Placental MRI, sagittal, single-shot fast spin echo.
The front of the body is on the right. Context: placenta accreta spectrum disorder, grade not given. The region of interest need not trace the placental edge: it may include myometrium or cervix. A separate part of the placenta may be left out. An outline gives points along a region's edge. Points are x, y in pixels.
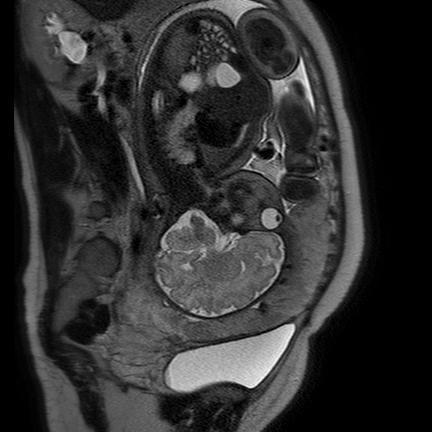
Measurements: The placenta accreta region of interest fills about 6% of the picture.
Position of the placenta accreta region of interest: outline (324, 189) (289, 215) (288, 231) (293, 244) (290, 276) (268, 297) (264, 309) (200, 323) (188, 322) (165, 305) (152, 288) (149, 233) (120, 295) (122, 316) (134, 332) (155, 344) (172, 348) (258, 334) (287, 322) (323, 293) (338, 260) (342, 229) (333, 201).